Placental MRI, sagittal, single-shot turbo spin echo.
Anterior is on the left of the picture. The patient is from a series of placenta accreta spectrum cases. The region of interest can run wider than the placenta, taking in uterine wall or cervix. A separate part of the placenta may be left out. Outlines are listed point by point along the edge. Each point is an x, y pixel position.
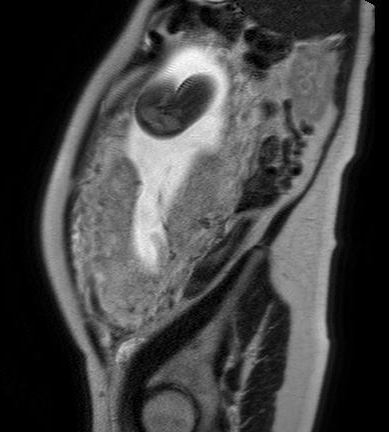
Placental region of interest: outline 122,159 129,159 136,183 129,223 133,260 152,277 168,272 164,217 193,166 215,160 237,168 243,177 219,231 190,267 168,309 146,324 124,327 88,304 71,260 73,203 101,167.
- The region fills about 9% of the picture.
- It spans about 40% of the picture's height.